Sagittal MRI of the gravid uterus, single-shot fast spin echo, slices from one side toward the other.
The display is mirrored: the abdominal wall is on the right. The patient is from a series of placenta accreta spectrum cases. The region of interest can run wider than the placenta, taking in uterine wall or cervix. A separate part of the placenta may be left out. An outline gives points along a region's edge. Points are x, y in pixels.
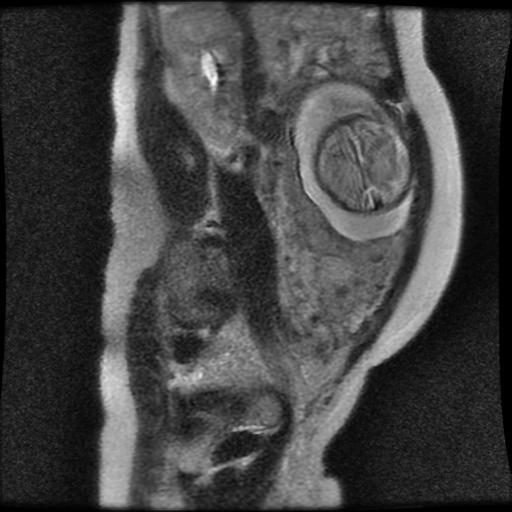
Image 1: placenta accreta region of interest, outline (283, 128) (261, 177) (282, 252) (283, 285) (314, 329) (354, 330) (383, 293) (403, 234) (364, 244) (336, 234) (301, 188).
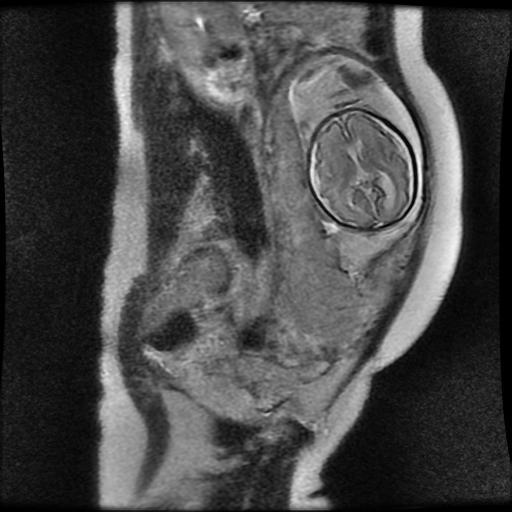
Image 2: region of interest, outline (278, 89) (264, 137) (276, 330) (297, 347) (342, 353) (362, 341) (404, 274) (412, 229) (364, 279) (350, 281) (306, 197) (295, 125).
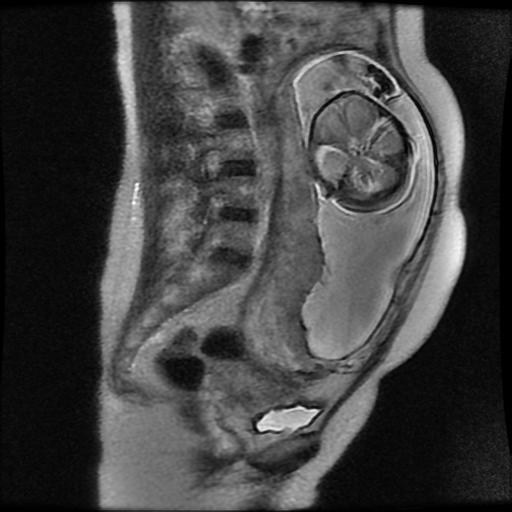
Image 3: region of interest, outline (286, 80) (276, 94) (273, 216) (265, 256) (243, 309) (243, 334) (239, 335) (252, 359) (279, 384) (303, 386) (324, 369) (351, 363) (373, 350) (377, 335) (350, 355) (334, 360) (313, 360) (301, 340) (299, 295) (315, 273) (318, 247) (307, 169).
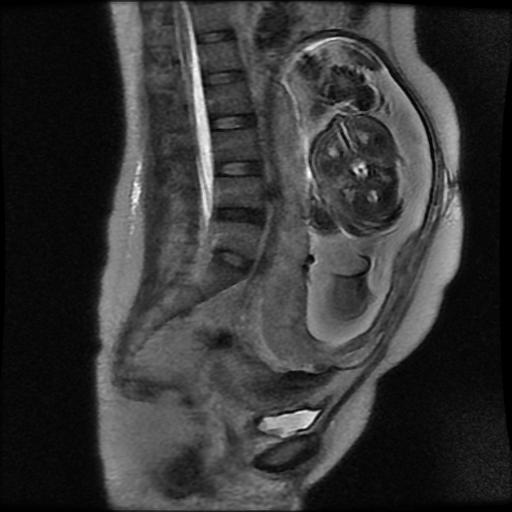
Image 4: region of interest, outline (277, 84) (270, 111) (276, 180) (271, 225) (240, 306) (235, 333) (241, 353) (220, 367) (235, 402) (255, 408) (289, 404) (331, 380) (336, 368) (358, 365) (381, 339) (420, 256) (413, 233) (396, 249) (394, 290) (385, 310) (356, 340) (328, 345) (305, 327) (311, 172) (301, 129).
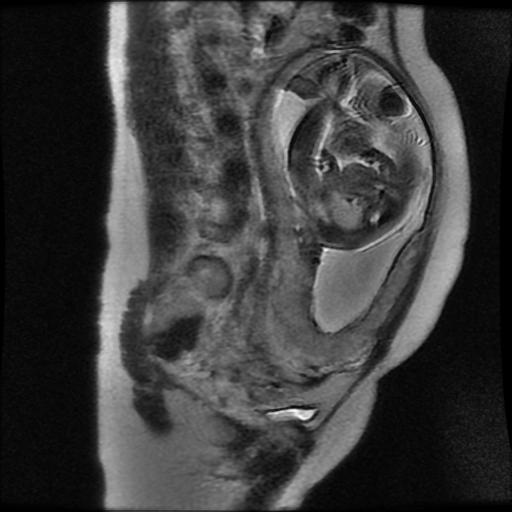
Image 5: region of interest, outline (261, 101) (254, 113) (254, 144) (270, 209) (272, 246) (255, 291) (251, 348) (258, 367) (269, 377) (309, 383) (322, 373) (343, 370) (362, 355) (406, 280) (421, 233) (413, 234) (406, 243) (368, 308) (341, 332) (319, 335) (311, 306) (315, 263) (302, 253) (278, 168) (268, 107).
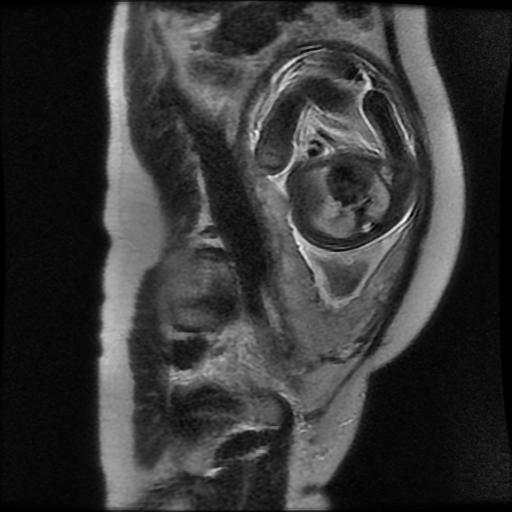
Image 6: region of interest, outline (241, 139) (239, 156) (243, 174) (273, 266) (273, 299) (279, 329) (300, 360) (340, 361) (357, 348) (387, 304) (405, 256) (412, 220) (391, 254) (349, 305) (343, 308) (324, 306) (317, 300) (302, 261) (294, 252) (285, 198) (250, 161).
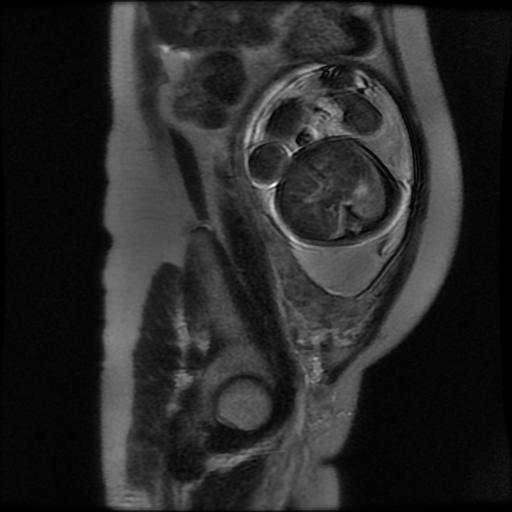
Image 7: region of interest, outline (252, 189) (247, 193) (267, 233) (273, 265) (301, 330) (297, 339) (306, 346) (337, 347) (370, 320) (384, 293) (399, 249) (378, 278) (364, 290) (352, 296) (335, 295) (304, 275).
The region is largest on image 4.